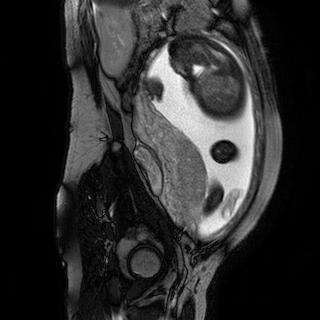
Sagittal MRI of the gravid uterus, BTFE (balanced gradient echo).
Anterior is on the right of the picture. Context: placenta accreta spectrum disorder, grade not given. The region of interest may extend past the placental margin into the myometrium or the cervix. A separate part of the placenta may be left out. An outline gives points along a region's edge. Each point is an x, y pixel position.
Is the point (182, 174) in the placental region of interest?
Yes.
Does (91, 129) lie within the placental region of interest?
No.
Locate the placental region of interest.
Placental region of interest: outline 181,134 144,144 155,152 162,165 163,184 158,198 180,228 190,235 196,226 202,205 205,169 195,146.